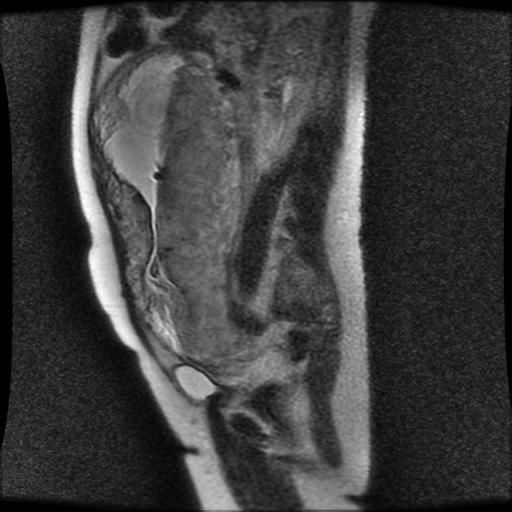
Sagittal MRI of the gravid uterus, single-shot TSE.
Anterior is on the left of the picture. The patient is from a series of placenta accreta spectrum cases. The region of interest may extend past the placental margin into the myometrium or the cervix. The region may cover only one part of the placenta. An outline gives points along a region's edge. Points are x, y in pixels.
Placental region of interest: outline (190, 68) (198, 68) (225, 99) (236, 125) (238, 213) (227, 253) (228, 289) (230, 314) (254, 356) (232, 372) (208, 370) (183, 349) (185, 292) (162, 266) (158, 247) (162, 138) (180, 69).
At its thickest the region measures about 25% of its long extent. It fills about 7% of the picture.